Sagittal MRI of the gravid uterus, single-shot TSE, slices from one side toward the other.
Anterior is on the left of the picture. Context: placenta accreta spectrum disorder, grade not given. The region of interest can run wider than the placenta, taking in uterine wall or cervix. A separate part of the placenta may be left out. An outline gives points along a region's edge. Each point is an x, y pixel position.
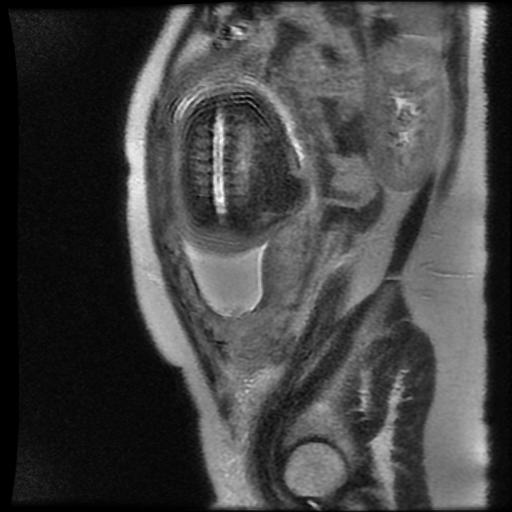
Image 1: region of interest for placenta accreta, outline 311,203 321,204 317,242 310,268 279,331 275,348 258,370 232,375 216,354 172,264 172,240 179,246 190,268 199,296 214,311 230,319 245,317 258,310 265,295 265,277 275,238.
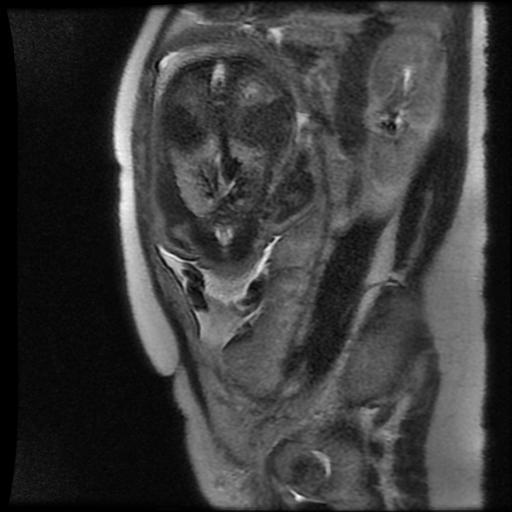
Image 2: region of interest, outline 320,206 326,208 317,282 298,318 291,353 274,380 268,401 246,401 225,380 205,374 195,360 154,275 154,253 174,277 201,340 215,349 222,348 245,337 255,325 271,283 270,258 276,240 299,228.
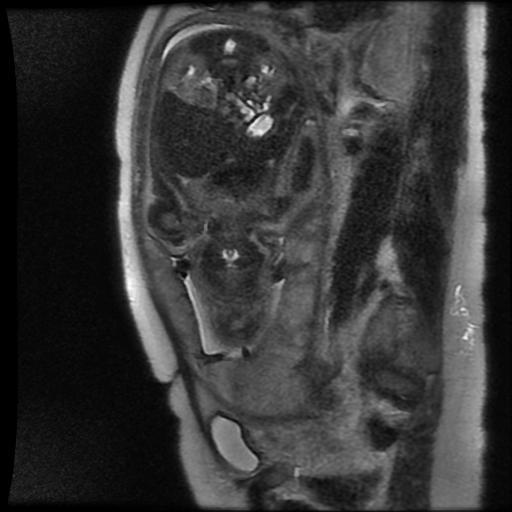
Image 3: region of interest, outline 324,198 317,292 303,363 312,392 312,411 292,421 252,419 217,395 185,356 152,281 142,239 153,241 190,296 203,350 214,359 246,359 257,352 273,329 282,304 291,236 302,217.
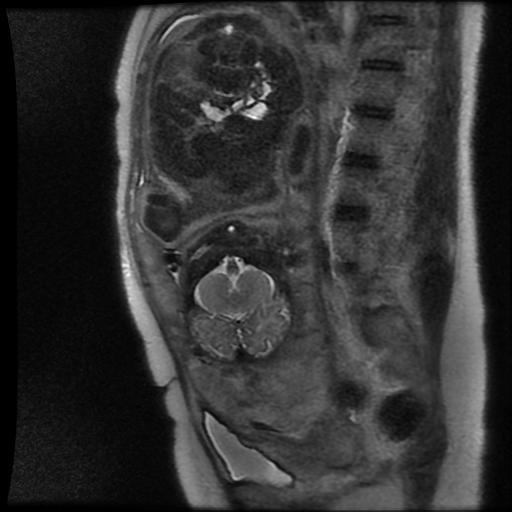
Image 4: region of interest, outline 306,199 311,199 311,239 332,385 354,432 342,464 300,478 272,463 261,451 242,444 203,400 147,278 136,239 142,234 161,251 175,286 177,323 209,362 248,369 277,359 294,328 300,216.
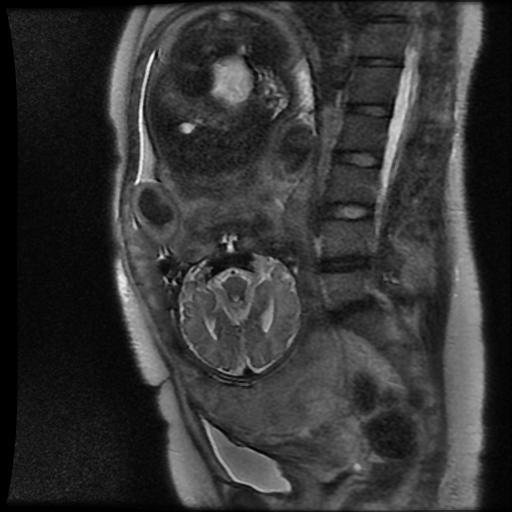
Image 5: region of interest, outline 313,163 311,228 346,370 348,406 357,438 357,454 349,464 323,470 310,459 269,455 242,443 202,409 147,307 132,270 126,232 127,212 158,259 193,369 215,383 262,383 282,369 304,328 306,307 286,238 284,208.
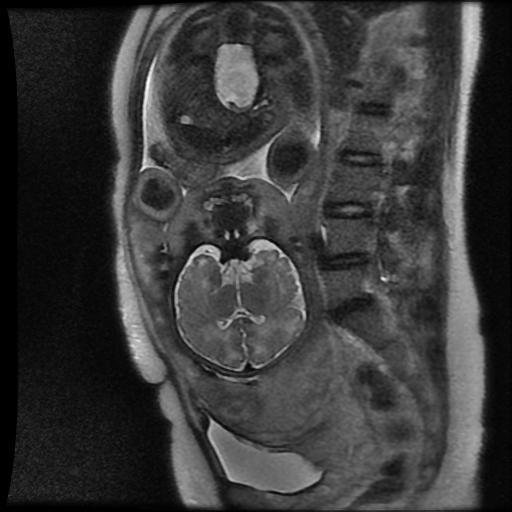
Image 6: region of interest, outline 129,205 162,233 169,306 178,335 213,376 241,384 258,381 291,355 312,319 316,259 329,327 340,350 339,390 320,424 300,441 283,446 254,441 232,431 201,407 158,334 127,225.
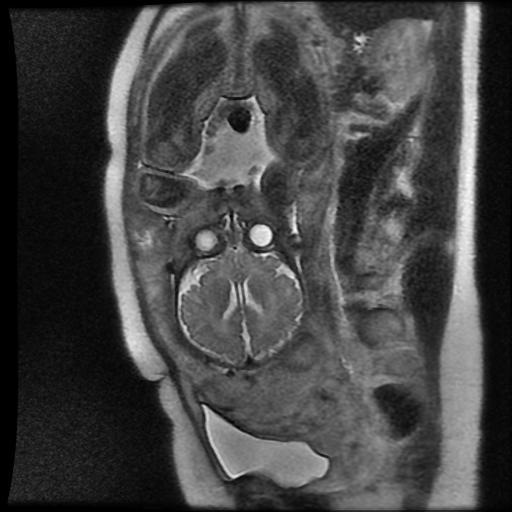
Image 7: region of interest, outline 329,144 328,285 330,339 337,364 333,396 317,431 301,438 264,437 227,422 209,407 168,353 136,282 128,236 128,194 129,190 152,205 171,231 169,270 176,328 200,356 224,372 264,373 304,343 308,313 299,190 302,172.
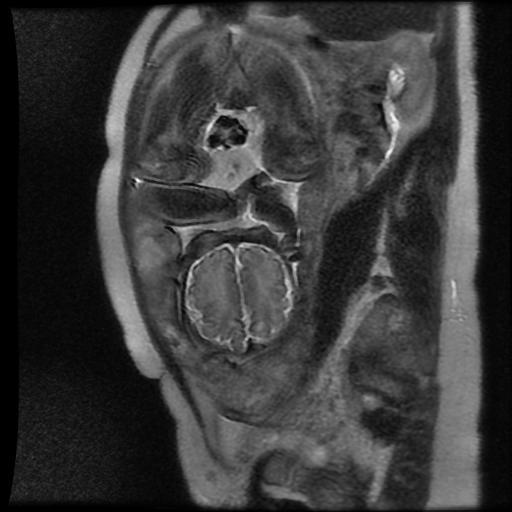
Image 8: region of interest, outline 326,171 324,215 314,261 311,341 303,369 288,397 267,418 233,416 196,385 150,317 128,226 131,200 176,237 175,310 192,340 226,363 244,364 268,355 291,335 300,268 297,188.
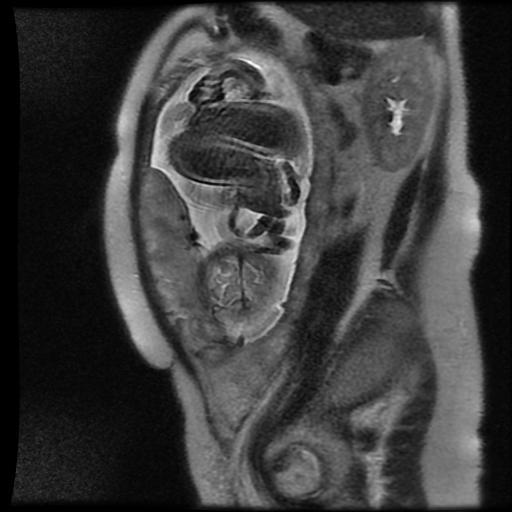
Image 9: region of interest, outline 315,93 327,115 332,154 319,251 306,269 298,314 259,387 241,413 227,415 213,398 204,365 184,344 162,308 143,245 141,170 152,170 166,179 183,204 204,300 219,334 235,347 269,336 294,290 307,232 317,149.
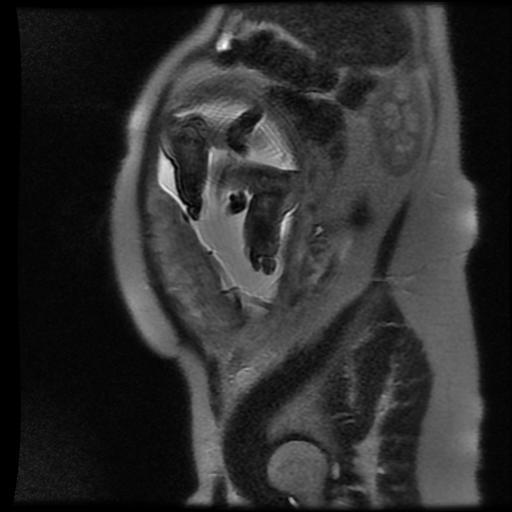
Image 10: region of interest, outline 153,188 176,205 221,291 233,303 240,325 219,336 208,334 197,331 176,308 157,257 150,203.